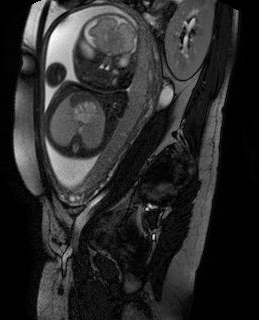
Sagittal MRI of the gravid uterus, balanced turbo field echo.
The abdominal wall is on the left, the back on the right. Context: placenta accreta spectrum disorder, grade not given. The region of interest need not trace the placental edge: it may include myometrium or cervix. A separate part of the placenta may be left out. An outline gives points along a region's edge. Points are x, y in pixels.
Position of the region of interest for placenta accreta: outline (141, 19) (153, 35) (160, 51) (161, 90) (156, 108) (131, 141) (111, 179) (99, 193) (86, 203) (68, 204) (81, 191) (86, 177) (101, 156) (119, 120) (129, 108) (132, 85) (140, 61).
- The region spans about 60% of the picture's height.
- It takes up about 5% of the picture's area.